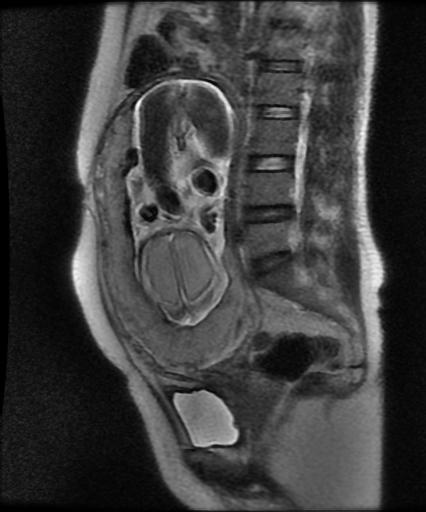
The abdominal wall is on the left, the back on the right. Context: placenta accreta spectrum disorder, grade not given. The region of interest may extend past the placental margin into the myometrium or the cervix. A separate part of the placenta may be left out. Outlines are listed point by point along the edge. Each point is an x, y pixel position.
MRI of the pelvis in pregnancy, sagittal plane, single-shot turbo spin echo.
Position of the region of interest for placenta accreta: outline (128, 113) (121, 169) (124, 227) (132, 274) (144, 298) (179, 328) (201, 325) (221, 304) (229, 287) (224, 257) (229, 221) (238, 263) (259, 303) (255, 332) (241, 356) (222, 374) (186, 379) (169, 373) (134, 346) (109, 298) (96, 180) (111, 139).
From top to bottom the region covers roughly 50% of the picture. It takes up about 6% of the picture's area.